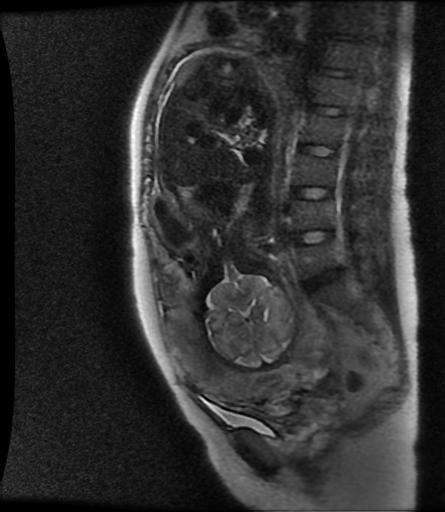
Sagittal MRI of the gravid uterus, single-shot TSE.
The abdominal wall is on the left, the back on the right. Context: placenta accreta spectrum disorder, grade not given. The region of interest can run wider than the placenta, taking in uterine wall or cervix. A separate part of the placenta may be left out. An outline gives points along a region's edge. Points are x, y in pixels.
The placental region of interest fills about 5% of the picture. From top to bottom the region covers roughly 40% of the picture.
Placental region of interest: outline (146, 222) (161, 250) (185, 278) (193, 322) (218, 366) (243, 373) (281, 368) (294, 358) (300, 343) (299, 288) (315, 304) (328, 327) (331, 375) (337, 388) (329, 415) (306, 427) (279, 429) (268, 418) (220, 400) (192, 377) (164, 333) (148, 257).